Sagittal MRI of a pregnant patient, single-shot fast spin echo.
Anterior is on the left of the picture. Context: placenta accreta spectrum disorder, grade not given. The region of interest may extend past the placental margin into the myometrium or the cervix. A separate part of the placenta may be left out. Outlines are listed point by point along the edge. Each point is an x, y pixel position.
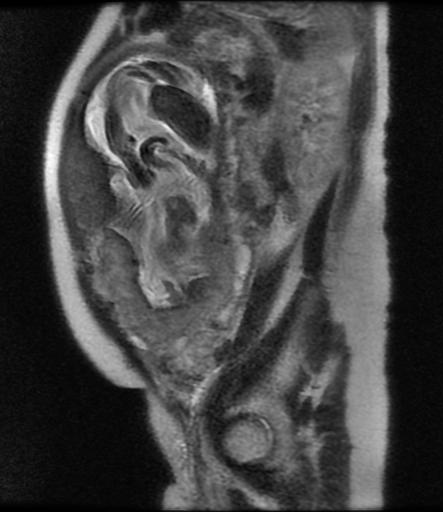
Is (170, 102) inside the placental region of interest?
No, it lies outside the region.
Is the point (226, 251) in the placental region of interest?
Yes, it lies within the region.
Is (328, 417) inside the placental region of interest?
No.
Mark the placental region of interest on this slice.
Placental region of interest: outline 232,176 251,250 252,277 234,327 213,352 209,373 201,380 177,379 121,332 90,276 89,245 105,225 129,244 134,281 145,302 157,309 188,308 209,288 198,236 220,199 225,180.